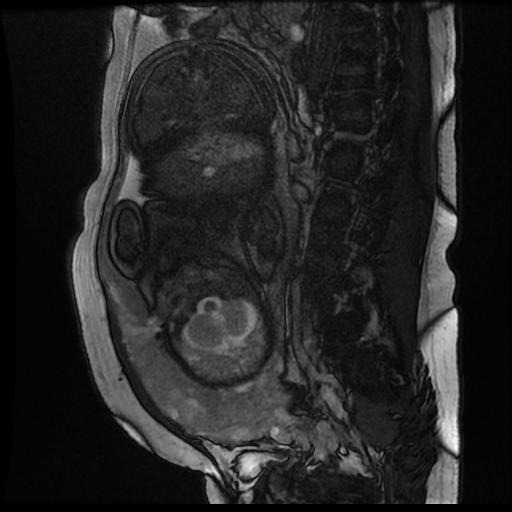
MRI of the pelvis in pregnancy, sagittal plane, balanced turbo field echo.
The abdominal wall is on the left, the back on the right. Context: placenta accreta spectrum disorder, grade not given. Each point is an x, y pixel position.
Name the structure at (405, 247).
Paraspinal muscle.
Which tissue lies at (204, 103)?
Fetal trunk.
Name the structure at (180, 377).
Placenta.